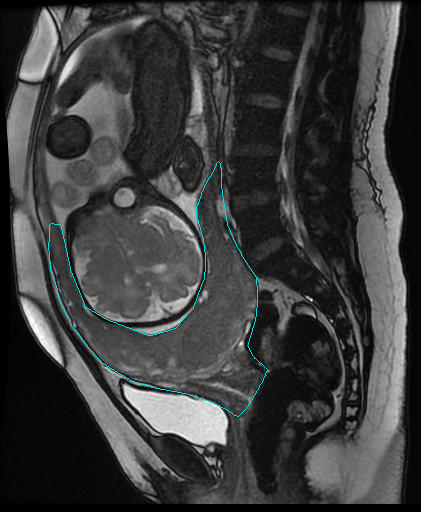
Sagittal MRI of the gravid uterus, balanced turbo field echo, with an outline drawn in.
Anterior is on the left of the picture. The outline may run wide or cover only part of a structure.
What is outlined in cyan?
The placental region of interest. From top to bottom the region covers roughly 50% of the picture.